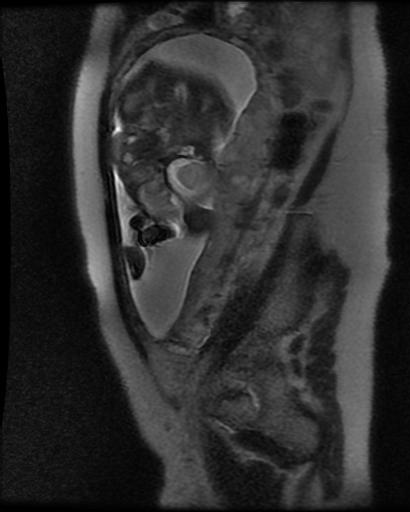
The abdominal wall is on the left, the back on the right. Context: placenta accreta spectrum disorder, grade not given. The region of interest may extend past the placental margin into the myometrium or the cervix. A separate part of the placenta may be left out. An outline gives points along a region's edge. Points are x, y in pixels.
Placental MRI, sagittal, single-shot turbo spin echo.
Region of interest for placenta accreta: outline 267,81 280,83 282,122 261,193 232,252 199,346 186,354 170,349 193,272 213,232 222,151 235,139 245,110.
- The region takes up about 5% of the picture's area.
- At its thickest the region measures about 15% of its long extent.